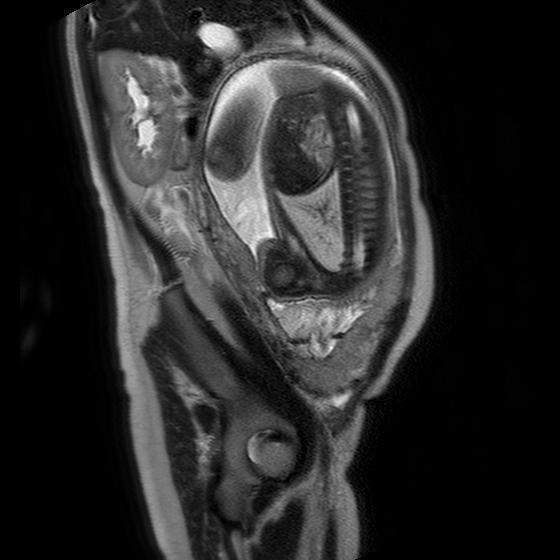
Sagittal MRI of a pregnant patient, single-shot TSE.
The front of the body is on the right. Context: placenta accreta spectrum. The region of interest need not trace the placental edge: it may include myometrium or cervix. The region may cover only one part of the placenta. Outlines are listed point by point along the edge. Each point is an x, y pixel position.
Measurements: The placenta accreta region of interest spans about 30% of the picture's height. It takes up about 2% of the picture's area.
Placenta accreta region of interest: outline 214,232 213,246 225,271 242,295 271,351 292,376 308,391 316,393 333,391 362,376 382,342 398,302 401,260 389,274 366,314 355,324 338,350 322,359 303,360 276,342 260,307 252,262 246,247 234,238.